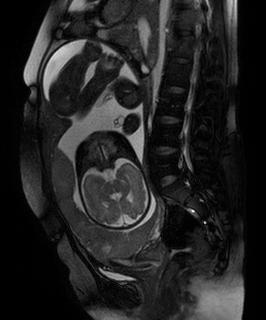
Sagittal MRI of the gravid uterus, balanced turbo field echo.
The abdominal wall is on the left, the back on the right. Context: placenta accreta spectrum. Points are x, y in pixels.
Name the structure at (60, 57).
Amniotic fluid.
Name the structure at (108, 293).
Pubic bone.
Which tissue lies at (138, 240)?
Placenta.
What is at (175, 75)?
Maternal vertebral body.
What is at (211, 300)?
Subcutaneous fat.